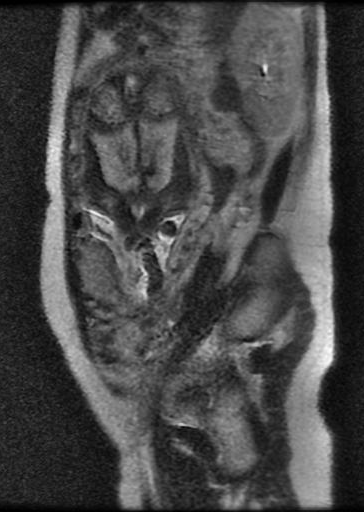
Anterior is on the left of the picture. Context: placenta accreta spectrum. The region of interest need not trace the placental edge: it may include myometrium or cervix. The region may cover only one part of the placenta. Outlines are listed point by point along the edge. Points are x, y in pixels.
MRI of the pelvis in pregnancy, sagittal plane, single-shot fast spin echo, slices from one side toward the other.
Image 1: region of interest for placenta accreta, outline 208,223 206,245 185,276 152,356 149,359 102,356 93,341 86,314 75,239 98,243 115,261 124,294 146,307 190,259.
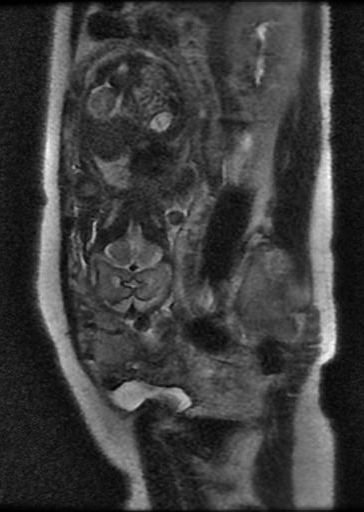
Image 2: region of interest, outline 204,205 208,210 198,273 180,331 187,348 185,382 153,384 131,379 111,389 103,383 77,331 72,309 71,246 76,241 80,268 92,296 137,333 151,352 161,353 170,336 179,238 196,209.
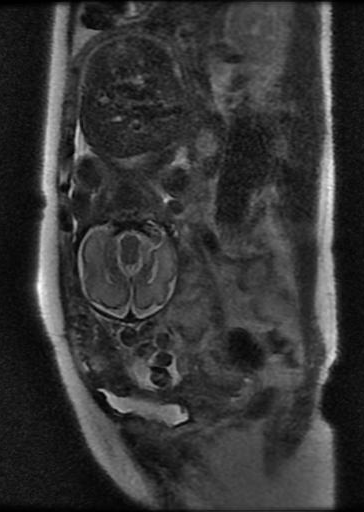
Image 3: region of interest, outline 191,232 203,248 220,302 222,353 241,371 237,390 222,408 206,409 146,401 98,388 79,352 65,298 69,240 75,241 77,279 88,304 99,315 128,371 147,390 168,394 178,389 183,378 168,309 181,283 184,245.
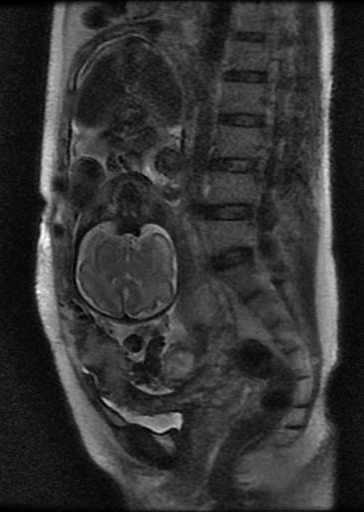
Image 4: region of interest, outline 180,206 189,213 209,275 231,313 241,396 233,405 214,411 138,415 111,401 86,375 57,288 58,235 69,235 71,284 79,305 100,332 120,346 132,382 149,395 170,395 177,390 164,378 163,365 171,350 189,347 191,334 179,315.
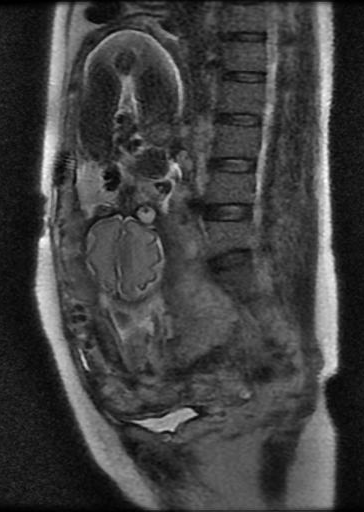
Image 5: region of interest, outline 190,170 189,216 203,247 205,268 233,305 241,324 250,391 220,407 182,403 159,415 121,418 109,411 85,360 64,267 62,200 68,183 94,302 128,371 141,371 146,364 160,362 164,341 171,334 166,296 167,228 176,195.
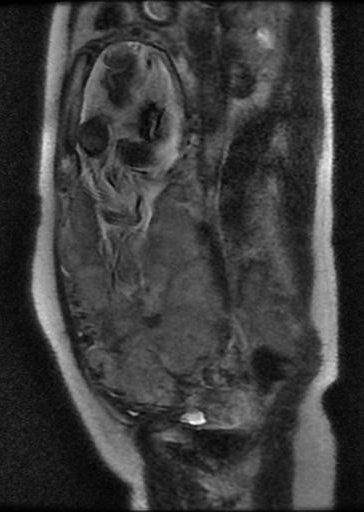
Image 6: region of interest, outline 192,122 207,252 233,334 222,378 193,387 177,411 137,408 108,392 79,338 61,259 67,192 72,169 94,204 102,251 122,292 140,291 153,198 172,177.
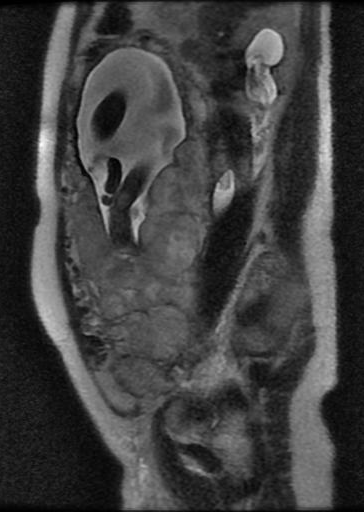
Image 7: region of interest, outline 197,128 205,200 196,321 163,392 133,395 92,366 66,240 68,143 93,190 106,238 130,254 147,219 152,184.
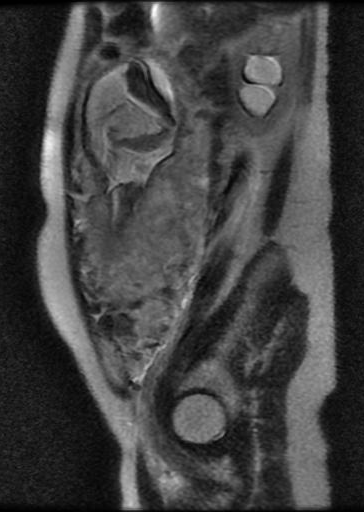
Image 8: region of interest, outline 172,59 208,106 197,258 172,324 147,337 105,311 93,312 80,289 72,180 81,148 100,176 112,235 126,231 178,136.
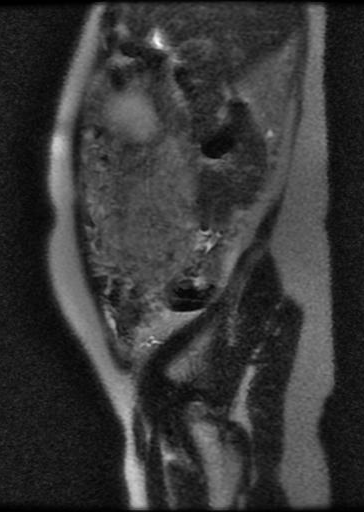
Image 9: region of interest, outline 89,128 145,153 159,137 175,136 192,148 198,222 178,266 152,291 126,296 97,282 82,169.